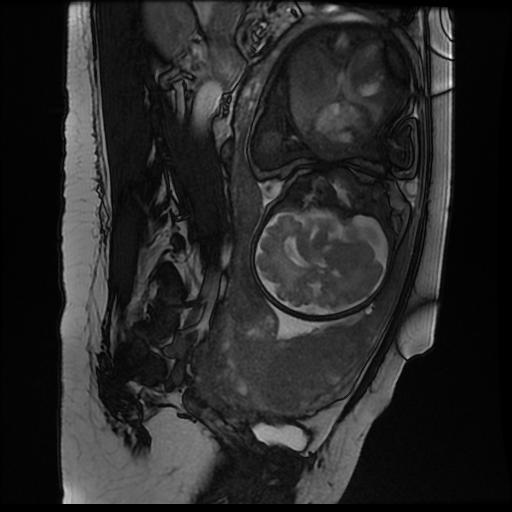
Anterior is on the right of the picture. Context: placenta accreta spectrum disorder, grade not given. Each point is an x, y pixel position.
Sagittal MRI of the gravid uterus, BTFE (balanced gradient echo).
Paraspinal muscle: (127, 56), (133, 127), (135, 183) and (122, 274).
Fetal trunk: (308, 100).
Iliopsoas muscle: (194, 167).
Fetal brain: (358, 275).
Placenta: (340, 348) and (262, 350).
Subcutaneous fat: (146, 474).